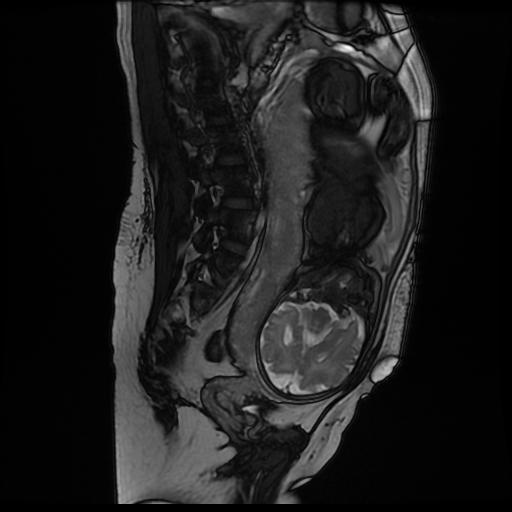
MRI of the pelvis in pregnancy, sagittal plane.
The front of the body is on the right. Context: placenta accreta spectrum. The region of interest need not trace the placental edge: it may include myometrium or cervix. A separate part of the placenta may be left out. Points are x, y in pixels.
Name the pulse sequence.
Balanced steady-state free precession.
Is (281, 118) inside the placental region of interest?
Yes.
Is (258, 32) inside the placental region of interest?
No, it lies outside the region.